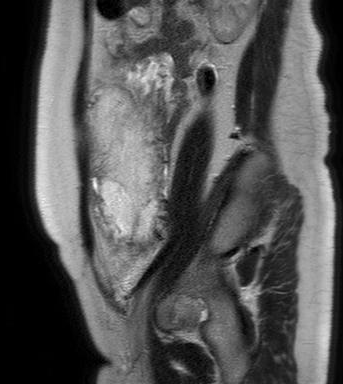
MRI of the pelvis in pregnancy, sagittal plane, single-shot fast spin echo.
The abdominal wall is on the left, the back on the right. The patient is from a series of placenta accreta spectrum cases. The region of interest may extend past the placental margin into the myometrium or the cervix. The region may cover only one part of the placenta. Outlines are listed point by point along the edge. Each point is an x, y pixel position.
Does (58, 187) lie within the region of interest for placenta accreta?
No.
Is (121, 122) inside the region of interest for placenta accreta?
Yes, it lies within the region.
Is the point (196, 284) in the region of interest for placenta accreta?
No, it lies outside the region.
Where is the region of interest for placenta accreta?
Region of interest for placenta accreta: outline (105, 89) (122, 89) (143, 98) (158, 112) (165, 131) (158, 224) (139, 246) (122, 245) (103, 233) (96, 209) (91, 101).